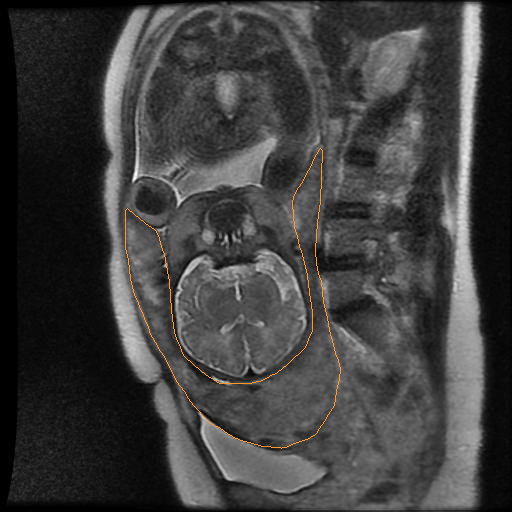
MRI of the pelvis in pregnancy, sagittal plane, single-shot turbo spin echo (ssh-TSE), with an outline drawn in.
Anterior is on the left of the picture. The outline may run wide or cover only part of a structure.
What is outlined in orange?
The placental region of interest. It spans about 60% of the picture's height. It fills about 6% of the picture.